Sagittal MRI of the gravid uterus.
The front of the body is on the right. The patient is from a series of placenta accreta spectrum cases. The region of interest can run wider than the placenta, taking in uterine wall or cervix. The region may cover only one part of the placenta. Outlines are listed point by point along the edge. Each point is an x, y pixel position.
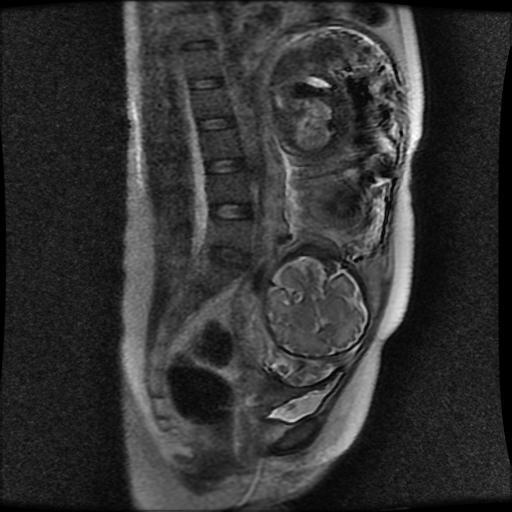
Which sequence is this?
Single-shot turbo spin echo.
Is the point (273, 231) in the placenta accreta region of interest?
Yes.
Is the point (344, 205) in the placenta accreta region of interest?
No, it lies outside the region.
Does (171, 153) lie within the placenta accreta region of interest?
No, it lies outside the region.
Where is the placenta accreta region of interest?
Placenta accreta region of interest: outline 255,91 264,184 258,247 246,272 235,310 234,340 246,367 232,389 237,406 251,412 297,396 299,391 299,388 280,384 267,377 261,369 264,350 262,325 256,296 251,292 251,279 274,249 287,239 287,227 282,219 281,207 284,192 283,165 269,135 261,96.